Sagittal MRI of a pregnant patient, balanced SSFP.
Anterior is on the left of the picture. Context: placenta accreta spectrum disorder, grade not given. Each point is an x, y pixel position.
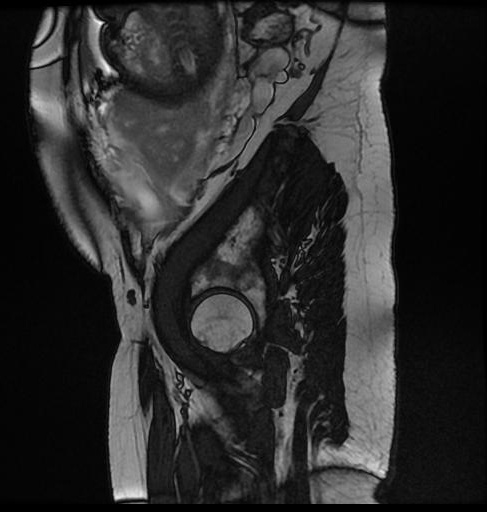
Maternal bowel: (294, 55).
Placenta: (184, 181).
Iliopsoas muscle: (214, 224).
Subcutaneous fat: (366, 283).
Gluteal muscle: (324, 318).
Femoral head: (222, 333).